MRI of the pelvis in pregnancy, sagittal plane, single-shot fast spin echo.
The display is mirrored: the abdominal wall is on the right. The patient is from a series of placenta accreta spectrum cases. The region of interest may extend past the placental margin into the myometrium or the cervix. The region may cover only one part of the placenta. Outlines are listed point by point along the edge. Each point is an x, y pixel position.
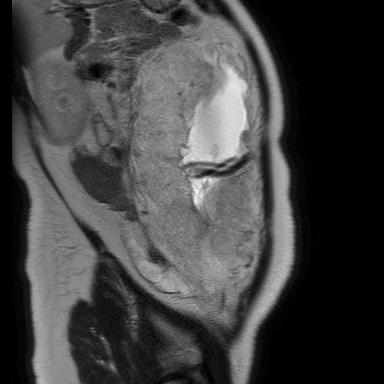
From top to bottom the placental region of interest covers roughly 70% of the picture. It is at most about 30% as thick as it is long.
{"placental region of interest": "outline 191,37 148,51 132,76 127,172 137,217 158,253 180,273 195,299 219,298 227,297 255,270 264,220 263,167 216,184 206,200 205,215 192,204 179,150 187,137 193,102 208,96 225,75"}